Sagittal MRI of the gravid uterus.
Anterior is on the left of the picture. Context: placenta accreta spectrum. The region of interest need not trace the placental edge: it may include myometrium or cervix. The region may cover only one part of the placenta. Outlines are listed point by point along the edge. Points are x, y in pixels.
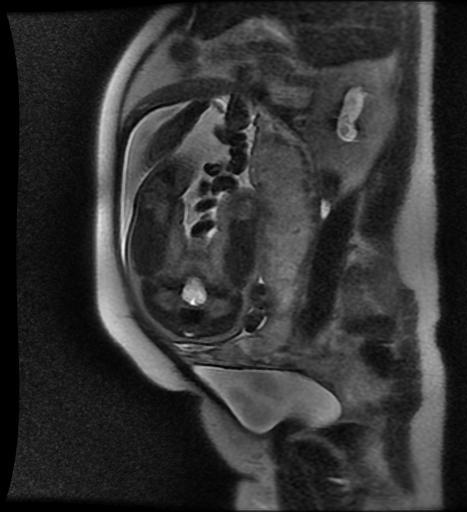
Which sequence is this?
Single-shot fast spin echo.
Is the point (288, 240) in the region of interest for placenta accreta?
Yes, it is inside.
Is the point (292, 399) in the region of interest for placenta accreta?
No.
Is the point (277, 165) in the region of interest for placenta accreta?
Yes, it is inside.
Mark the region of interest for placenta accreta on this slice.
Region of interest for placenta accreta: outline (262, 108) (284, 120) (308, 149) (319, 215) (298, 330) (315, 344) (326, 369) (232, 364) (207, 351) (253, 334) (270, 305) (262, 267) (265, 206) (251, 175).